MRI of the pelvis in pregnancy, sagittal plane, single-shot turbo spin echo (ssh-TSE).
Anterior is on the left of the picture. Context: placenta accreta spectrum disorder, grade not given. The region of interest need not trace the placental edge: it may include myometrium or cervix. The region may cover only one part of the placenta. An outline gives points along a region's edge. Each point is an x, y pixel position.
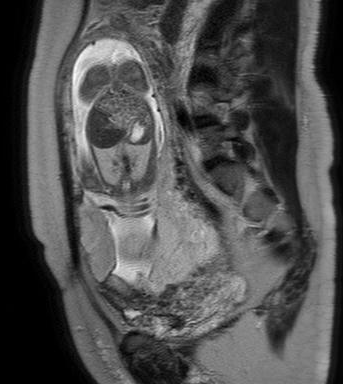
Region of interest for placenta accreta: outline (172, 131) (198, 202) (226, 249) (228, 270) (242, 284) (237, 298) (224, 308) (186, 325) (123, 308) (99, 290) (78, 240) (73, 208) (76, 188) (89, 197) (106, 223) (114, 250) (109, 275) (131, 285) (137, 271) (147, 277) (158, 250) (158, 161).
Measurements: The region takes up about 11% of the picture's area. From top to bottom the region covers roughly 50% of the picture.